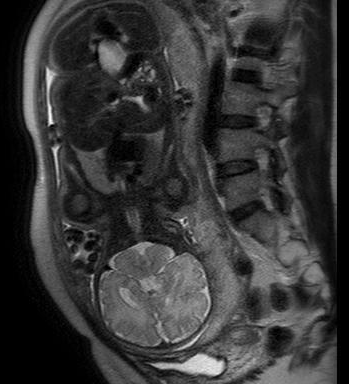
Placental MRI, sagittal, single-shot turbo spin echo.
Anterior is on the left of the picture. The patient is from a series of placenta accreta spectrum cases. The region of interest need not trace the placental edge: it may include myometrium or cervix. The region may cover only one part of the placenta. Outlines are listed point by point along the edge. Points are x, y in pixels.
From top to bottom the region of interest for placenta accreta covers roughly 90% of the picture. It takes up about 7% of the picture's area.
Region of interest for placenta accreta: outline 177,12 182,13 196,30 206,57 200,143 214,198 251,269 240,309 232,324 260,327 261,349 252,363 197,348 212,321 218,298 210,259 196,236 191,219 201,178 182,147 182,128 192,99 190,90 181,83 172,67 168,49 173,15.